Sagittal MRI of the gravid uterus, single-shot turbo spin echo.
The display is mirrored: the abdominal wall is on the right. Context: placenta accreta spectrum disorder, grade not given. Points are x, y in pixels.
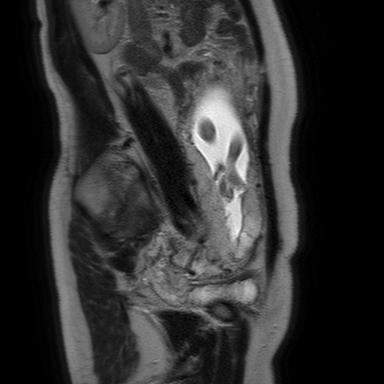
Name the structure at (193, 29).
Maternal bowel.
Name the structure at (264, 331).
Subcutaneous fat.
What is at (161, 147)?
Iliopsoas muscle.
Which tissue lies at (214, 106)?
Amniotic fluid.
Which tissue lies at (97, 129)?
Paraspinal muscle.